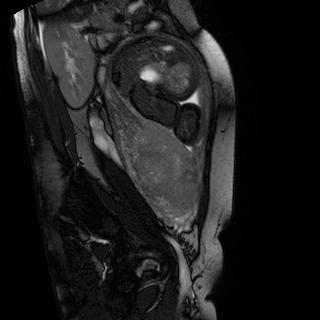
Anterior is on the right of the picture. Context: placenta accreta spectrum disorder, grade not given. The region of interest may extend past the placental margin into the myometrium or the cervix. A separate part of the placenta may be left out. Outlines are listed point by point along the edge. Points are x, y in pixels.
Placental MRI, sagittal, balanced SSFP.
- At its thickest the placental region of interest measures about 55% of its long extent.
Placental region of interest: outline (147, 122) (129, 127) (119, 137) (125, 165) (156, 215) (176, 231) (189, 231) (199, 210) (200, 165) (169, 132).